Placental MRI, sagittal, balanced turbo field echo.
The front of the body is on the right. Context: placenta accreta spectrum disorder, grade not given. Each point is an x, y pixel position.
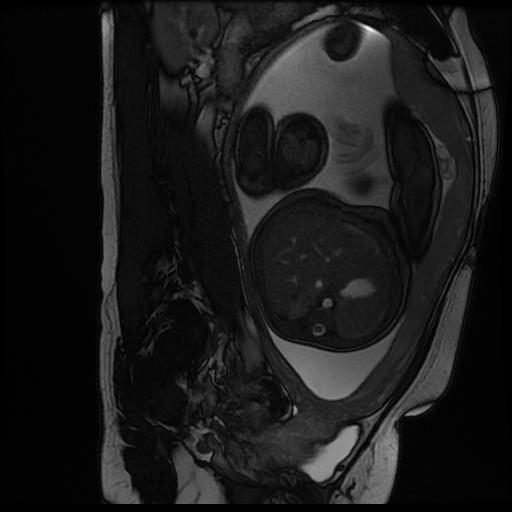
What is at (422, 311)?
Placenta.
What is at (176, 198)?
Iliopsoas muscle.
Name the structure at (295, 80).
Amniotic fluid.
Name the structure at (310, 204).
Fetal trunk.
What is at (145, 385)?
Gluteal muscle.